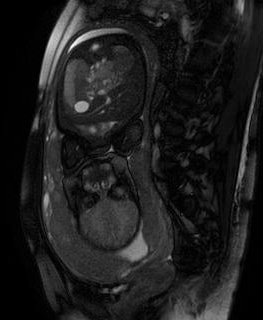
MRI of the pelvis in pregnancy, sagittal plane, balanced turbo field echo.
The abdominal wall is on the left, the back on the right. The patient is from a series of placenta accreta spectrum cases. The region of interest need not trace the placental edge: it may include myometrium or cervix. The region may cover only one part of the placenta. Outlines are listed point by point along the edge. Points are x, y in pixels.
- From top to bottom the placenta accreta region of interest covers roughly 85% of the picture.
Position of the placenta accreta region of interest: outline (146, 112) (152, 129) (150, 161) (153, 182) (171, 220) (173, 237) (170, 252) (154, 263) (170, 263) (172, 276) (159, 289) (142, 289) (130, 279) (107, 283) (82, 279) (66, 266) (53, 249) (43, 222) (44, 143) (54, 135) (58, 138) (60, 183) (71, 222) (81, 241) (98, 253) (136, 266) (147, 258) (150, 247) (142, 231) (144, 220) (139, 185) (132, 167) (132, 156) (142, 146) (145, 130) (143, 116); outline (128, 23) (131, 23) (144, 31) (156, 46) (158, 71) (150, 95) (148, 93) (150, 66) (145, 44) (126, 26).